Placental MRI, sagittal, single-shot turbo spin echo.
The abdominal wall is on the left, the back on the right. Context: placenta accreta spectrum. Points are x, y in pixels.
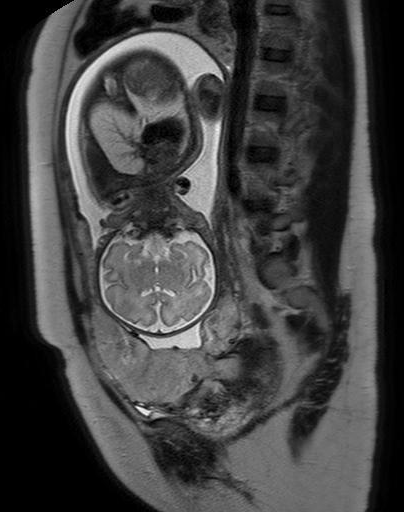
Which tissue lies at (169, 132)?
Fetal trunk.
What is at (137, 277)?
Fetal brain.
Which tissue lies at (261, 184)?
Maternal vertebral body.
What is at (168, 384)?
Placenta.
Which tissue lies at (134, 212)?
Fetal face or neck.